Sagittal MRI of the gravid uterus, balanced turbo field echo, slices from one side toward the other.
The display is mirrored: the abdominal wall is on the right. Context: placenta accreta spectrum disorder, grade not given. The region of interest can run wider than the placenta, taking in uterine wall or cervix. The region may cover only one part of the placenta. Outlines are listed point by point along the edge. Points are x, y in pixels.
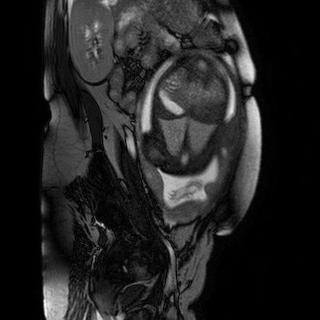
Image 1: placental region of interest, outline (138, 150) (142, 170) (149, 187) (160, 202) (164, 220) (169, 226) (191, 220) (197, 216) (214, 197) (220, 187) (221, 181) (207, 184) (207, 193) (204, 200) (194, 200) (176, 209) (170, 209) (163, 202) (162, 179).
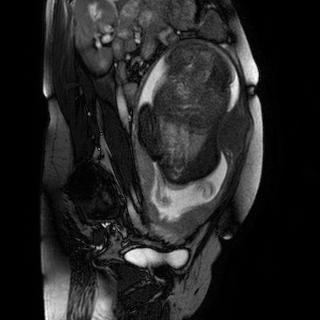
Image 2: region of interest, outline (135, 141) (132, 142) (134, 166) (149, 223) (150, 235) (154, 239) (161, 239) (171, 243) (184, 242) (198, 226) (211, 216) (221, 198) (223, 189) (205, 205) (187, 210) (177, 219) (160, 223) (157, 218) (156, 208) (150, 200) (153, 177) (150, 158).
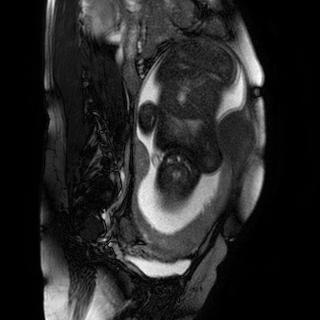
Image 3: region of interest, outline (135, 139) (133, 139) (134, 188) (131, 208) (142, 239) (130, 243) (129, 251) (132, 254) (139, 252) (150, 259) (154, 256) (170, 261) (191, 254) (224, 208) (232, 188) (234, 168) (226, 157) (221, 168) (218, 191) (212, 201) (186, 228) (174, 234) (163, 235) (150, 227) (139, 213) (135, 186) (147, 169) (148, 156) (141, 144).
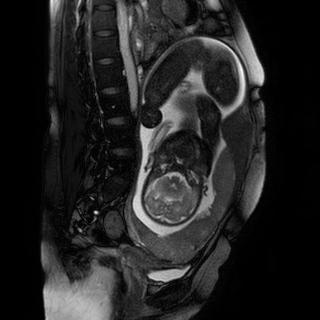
Image 4: region of interest, outline (226, 148) (215, 166) (216, 196) (208, 216) (175, 234) (159, 236) (141, 223) (129, 205) (127, 225) (139, 244) (121, 246) (120, 258) (126, 266) (143, 272) (181, 267) (200, 250) (236, 198) (240, 184) (236, 156).
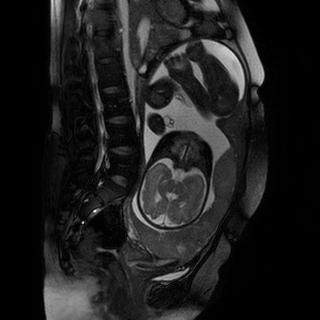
Image 5: region of interest, outline (232, 149) (216, 163) (212, 208) (182, 231) (151, 230) (133, 214) (130, 198) (124, 201) (124, 221) (131, 240) (124, 244) (124, 255) (134, 274) (167, 272) (188, 261) (213, 236) (231, 202) (236, 182).
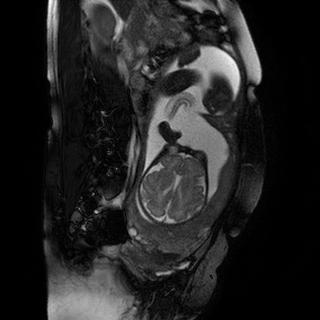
Image 6: region of interest, outline (230, 154) (210, 203) (200, 215) (186, 224) (174, 227) (150, 224) (138, 213) (134, 188) (127, 195) (124, 211) (132, 237) (129, 242) (121, 245) (120, 251) (127, 266) (136, 271) (168, 269) (171, 263) (178, 265) (201, 245) (230, 193) (235, 176).